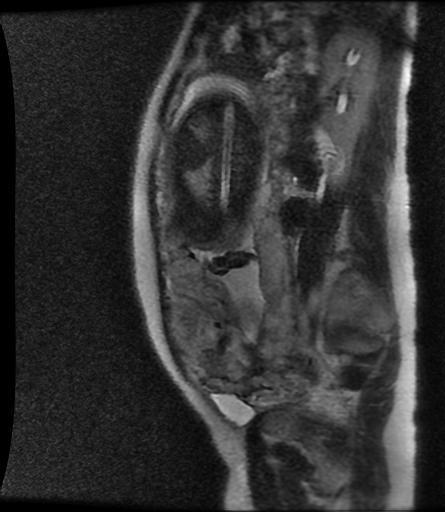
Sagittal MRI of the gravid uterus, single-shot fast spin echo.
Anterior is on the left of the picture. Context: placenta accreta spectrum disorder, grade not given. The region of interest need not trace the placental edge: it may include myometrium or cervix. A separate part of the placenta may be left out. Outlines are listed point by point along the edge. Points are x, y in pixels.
Placental region of interest: outline (276, 206) (296, 283) (301, 369) (309, 393) (299, 405) (263, 407) (201, 385) (183, 367) (168, 323) (161, 243) (168, 215) (198, 271) (231, 296) (238, 329) (255, 343) (264, 310) (257, 236).
The region takes up about 7% of the picture's area. It spans about 40% of the picture's height.